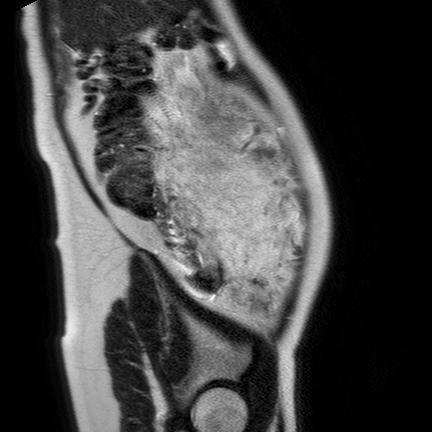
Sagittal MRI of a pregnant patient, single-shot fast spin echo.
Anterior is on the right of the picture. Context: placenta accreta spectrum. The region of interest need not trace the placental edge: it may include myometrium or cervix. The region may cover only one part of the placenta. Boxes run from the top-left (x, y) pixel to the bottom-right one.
From top to bottom the placenta accreta region of interest covers roughly 40% of the picture. It fills about 10% of the picture.
{"placenta accreta region of interest": "box (152, 142) to (303, 312)"}